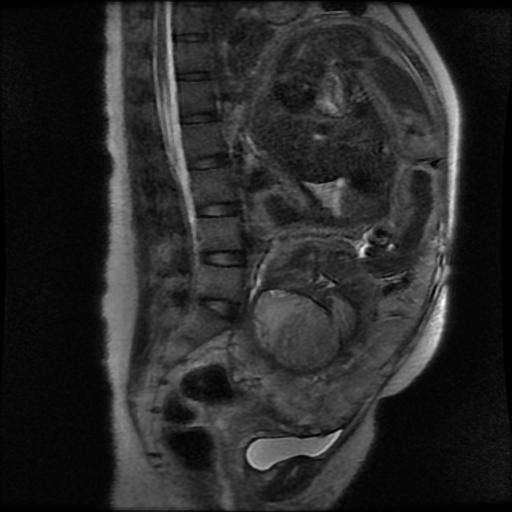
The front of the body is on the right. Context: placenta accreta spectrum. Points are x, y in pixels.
Sagittal MRI of a pregnant patient, single-shot TSE.
Fetal trunk: (263, 117) and (293, 158).
Fetal limb: (362, 209).
Subcutaneous fat: (120, 309).
Placenta: (390, 333).
Fetal brain: (316, 344).
Rectum or sigmoid colon: (192, 448).